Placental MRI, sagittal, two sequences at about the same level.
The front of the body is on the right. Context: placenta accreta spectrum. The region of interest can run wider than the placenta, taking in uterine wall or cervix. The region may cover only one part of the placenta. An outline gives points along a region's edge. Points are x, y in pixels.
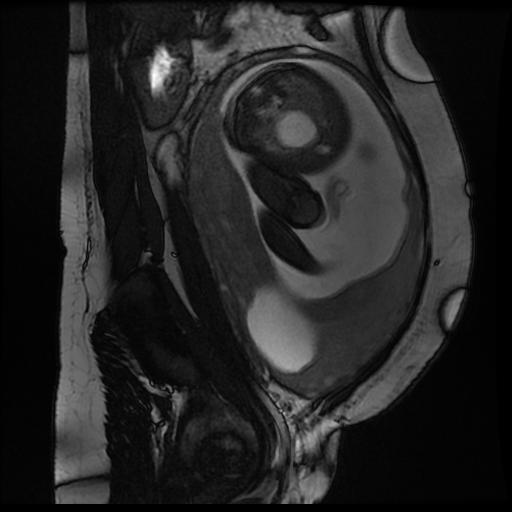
Image 1, balanced steady-state free precession: placenta accreta region of interest, outline 210,107 188,144 187,200 233,327 252,365 267,379 313,398 335,392 382,349 409,304 418,276 422,229 414,182 407,171 405,230 392,265 331,298 296,300 299,314 315,330 313,350 304,368 284,372 263,358 244,327 243,315 259,284 270,281 275,271 257,230 248,192 224,150 216,112.
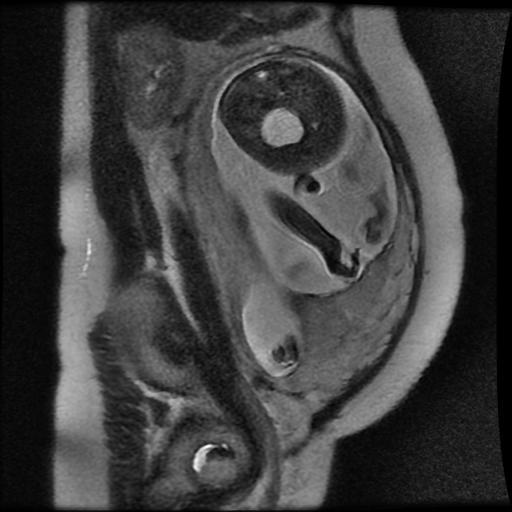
Image 2, single-shot TSE: region of interest, outline 206,111 198,113 188,135 190,194 203,249 247,368 290,390 342,387 376,358 399,322 414,272 416,211 412,198 383,249 348,283 322,295 289,292 299,323 299,368 288,376 272,377 254,355 244,315 246,288 264,274 264,261 217,174.